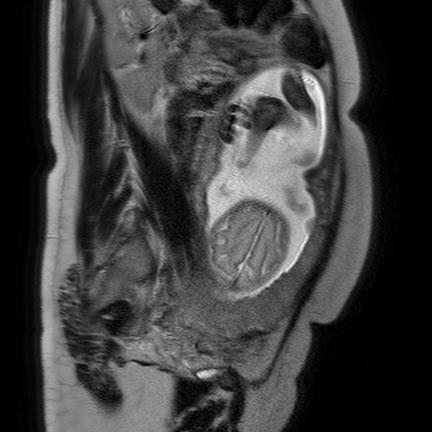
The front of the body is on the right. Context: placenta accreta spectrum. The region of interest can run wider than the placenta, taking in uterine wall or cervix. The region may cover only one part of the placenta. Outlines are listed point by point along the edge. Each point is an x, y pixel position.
Sagittal MRI of a pregnant patient, single-shot turbo spin echo (ssh-TSE).
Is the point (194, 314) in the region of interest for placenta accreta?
Yes, it is inside.
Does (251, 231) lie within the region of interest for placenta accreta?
No.
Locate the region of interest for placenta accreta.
Region of interest for placenta accreta: outline 317,216 312,236 296,261 260,294 214,302 204,270 198,263 171,300 162,326 173,349 221,357 247,353 259,343 297,296 328,244 325,226.